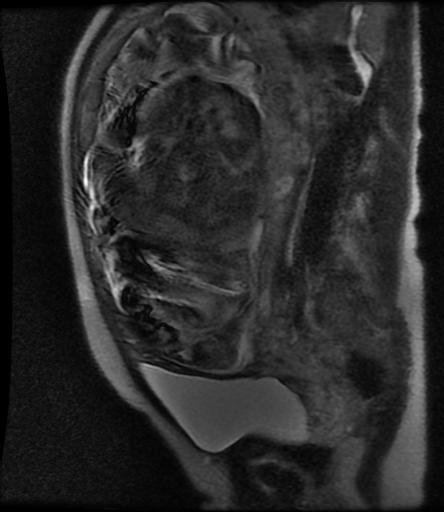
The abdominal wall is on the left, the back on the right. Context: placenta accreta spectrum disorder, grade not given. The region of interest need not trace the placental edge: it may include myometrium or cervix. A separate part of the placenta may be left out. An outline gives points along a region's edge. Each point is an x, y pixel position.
MRI of the pelvis in pregnancy, sagittal plane, single-shot TSE.
Position of the placental region of interest: outline (246, 10) (276, 14) (293, 32) (307, 80) (309, 168) (283, 251) (291, 270) (292, 333) (313, 350) (312, 371) (300, 378) (272, 377) (257, 367) (259, 258) (274, 187) (262, 115) (263, 61) (245, 24).
Measurements: At its thickest the region measures about 15% of its long extent.